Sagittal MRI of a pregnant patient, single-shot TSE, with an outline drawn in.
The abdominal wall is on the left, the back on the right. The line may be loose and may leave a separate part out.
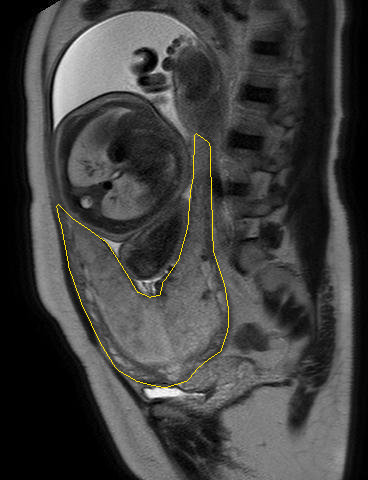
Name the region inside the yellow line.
The placenta accreta region of interest. It spans about 50% of the picture's height.